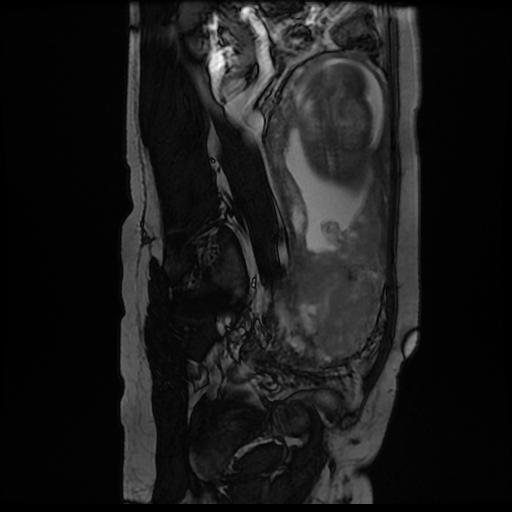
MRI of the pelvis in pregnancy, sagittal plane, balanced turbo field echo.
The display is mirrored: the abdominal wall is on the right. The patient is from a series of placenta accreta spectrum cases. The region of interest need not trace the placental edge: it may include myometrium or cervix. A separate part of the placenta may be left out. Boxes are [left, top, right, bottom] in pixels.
From top to bottom the region of interest for placenta accreta covers roughly 40% of the picture.
Position of the region of interest for placenta accreta: box [268, 165, 386, 369].